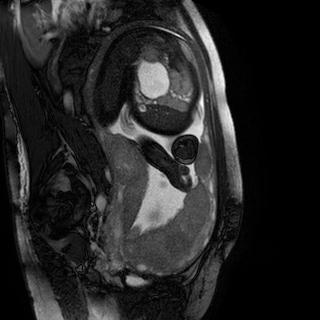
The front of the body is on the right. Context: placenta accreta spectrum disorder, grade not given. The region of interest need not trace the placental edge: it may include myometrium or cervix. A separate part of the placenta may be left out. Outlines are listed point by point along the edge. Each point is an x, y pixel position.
Sagittal MRI of a pregnant patient, balanced turbo field echo.
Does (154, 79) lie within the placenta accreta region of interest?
No.
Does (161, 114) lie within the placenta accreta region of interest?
No.
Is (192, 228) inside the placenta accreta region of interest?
Yes.
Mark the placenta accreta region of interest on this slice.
Placenta accreta region of interest: outline 207,123 195,163 198,185 186,196 184,208 168,227 141,237 139,227 130,232 129,225 146,189 144,161 134,144 102,131 112,190 100,248 115,263 145,275 168,274 184,268 203,250 216,222 216,177.